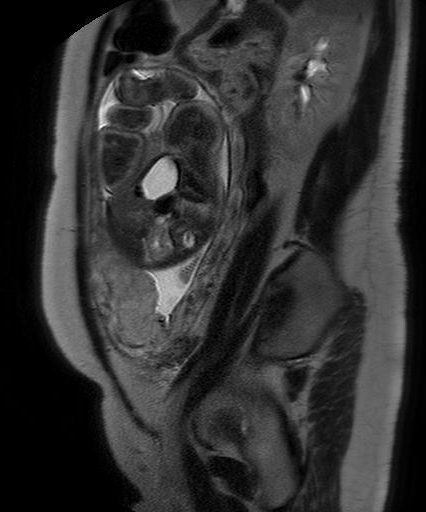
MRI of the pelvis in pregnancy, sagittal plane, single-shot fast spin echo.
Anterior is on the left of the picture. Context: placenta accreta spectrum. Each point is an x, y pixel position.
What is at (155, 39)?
Maternal bowel.
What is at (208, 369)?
Iliopsoas muscle.
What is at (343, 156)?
Paraspinal muscle.
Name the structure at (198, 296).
Myometrium.
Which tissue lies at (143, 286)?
Placenta.